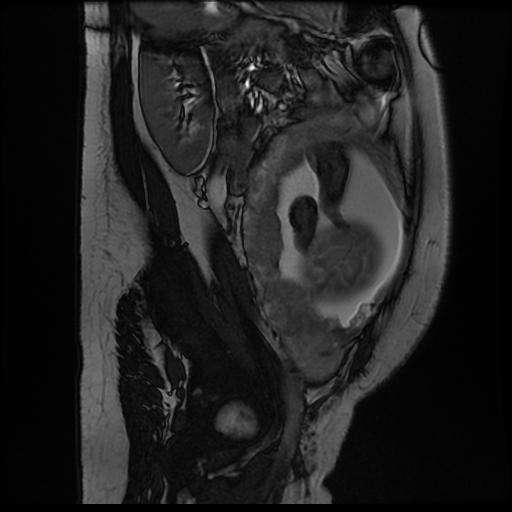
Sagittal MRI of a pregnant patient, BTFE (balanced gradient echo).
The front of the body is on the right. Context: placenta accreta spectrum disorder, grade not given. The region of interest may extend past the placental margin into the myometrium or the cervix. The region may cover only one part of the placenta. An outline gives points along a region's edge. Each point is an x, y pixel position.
The placenta accreta region of interest fills about 4% of the picture. From top to bottom the region covers roughly 50% of the picture.
Placenta accreta region of interest: outline 324,118 297,123 281,132 259,154 246,178 243,246 250,290 299,379 324,380 353,344 352,329 357,328 340,327 338,316 321,319 295,283 278,278 282,247 274,186 279,177 299,165 311,144 338,132.